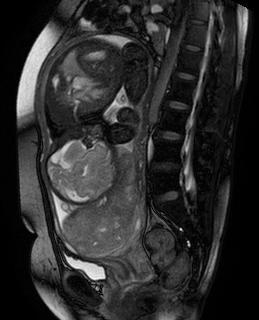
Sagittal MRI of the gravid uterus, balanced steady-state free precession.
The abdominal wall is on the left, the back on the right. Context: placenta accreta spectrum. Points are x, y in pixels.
Maternal vertebral body: (195, 34) and (172, 120).
Fetal trunk: (91, 68).
Fetal limb: (111, 136).
Fetal brain: (75, 179).
Placenta: (126, 232).
Rectum or sigmoid colon: (179, 269).